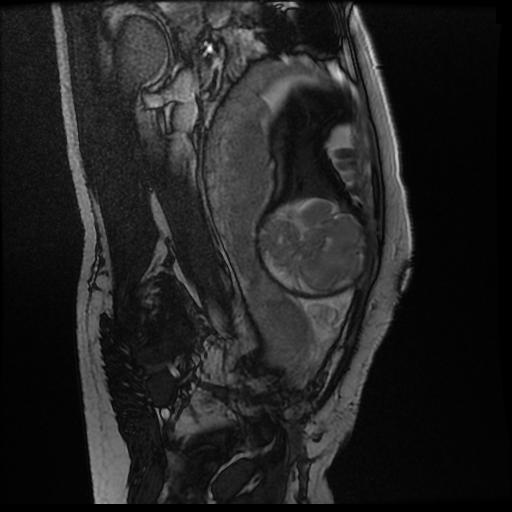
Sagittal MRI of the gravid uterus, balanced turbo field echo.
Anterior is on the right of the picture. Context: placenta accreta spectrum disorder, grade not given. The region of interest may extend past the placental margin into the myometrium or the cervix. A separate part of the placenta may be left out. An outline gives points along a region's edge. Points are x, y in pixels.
Position of the placental region of interest: outline 254,95 232,95 212,118 203,147 204,178 215,220 263,342 263,358 281,367 286,380 297,385 314,375 330,339 308,339 306,314 261,273 256,258 253,227 264,197 267,117.
At its thickest the region measures about 20% of its long extent. It spans about 55% of the picture's height.